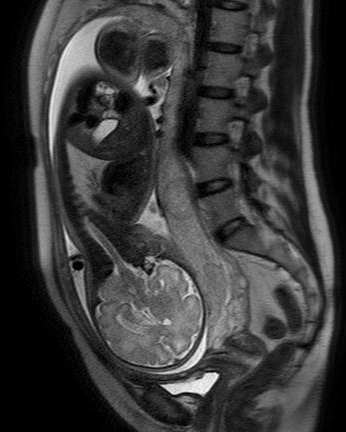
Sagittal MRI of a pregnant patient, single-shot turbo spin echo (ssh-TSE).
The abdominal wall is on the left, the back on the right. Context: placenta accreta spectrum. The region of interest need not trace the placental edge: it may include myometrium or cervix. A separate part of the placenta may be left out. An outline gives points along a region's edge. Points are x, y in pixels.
Position of the placenta accreta region of interest: outline 131,3 151,5 173,16 187,32 176,156 190,177 193,204 215,249 237,262 246,283 246,332 265,347 254,370 240,379 230,379 222,370 201,365 208,345 210,306 192,267 175,242 157,190 163,111 174,63 182,49 180,40 171,32 130,16 102,11.
The region fills about 8% of the picture.